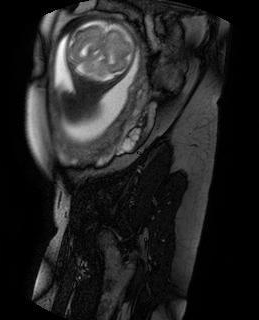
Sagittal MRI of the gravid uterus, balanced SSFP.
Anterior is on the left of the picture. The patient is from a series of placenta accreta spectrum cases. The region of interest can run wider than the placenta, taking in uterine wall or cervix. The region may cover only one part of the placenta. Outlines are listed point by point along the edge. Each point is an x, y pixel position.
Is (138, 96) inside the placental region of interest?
Yes, it is inside.
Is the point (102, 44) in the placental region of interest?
No, it lies outside the region.
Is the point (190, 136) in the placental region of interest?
No, it is outside.
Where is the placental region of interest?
Placental region of interest: outline (143, 51) (148, 97) (136, 123) (123, 137) (113, 155) (105, 164) (101, 166) (94, 164) (67, 166) (57, 153) (52, 136) (50, 87) (59, 129) (76, 143) (96, 142) (110, 129) (111, 124) (125, 107) (130, 90) (140, 70).